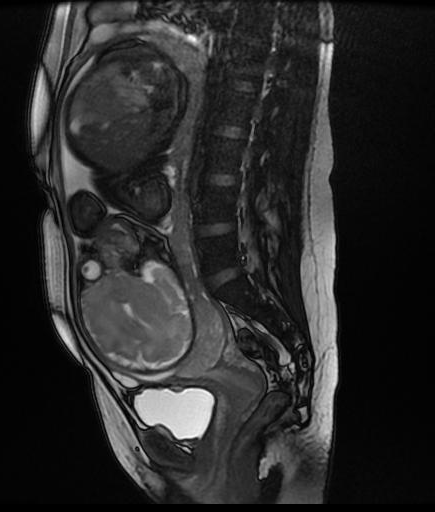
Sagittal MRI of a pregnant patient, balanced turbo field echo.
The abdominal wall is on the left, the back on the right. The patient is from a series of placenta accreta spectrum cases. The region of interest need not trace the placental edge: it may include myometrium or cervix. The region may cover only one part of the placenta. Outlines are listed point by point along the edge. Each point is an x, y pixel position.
The placenta accreta region of interest takes up about 5% of the picture's area. At its thickest the region measures about 15% of its long extent.
Position of the placenta accreta region of interest: outline 151,32 178,38 209,60 188,178 193,248 203,285 223,306 238,349 258,365 267,380 256,404 242,406 212,385 171,378 192,352 198,334 197,315 173,244 172,196 176,170 168,160 186,114 189,85 185,73 167,51 140,34.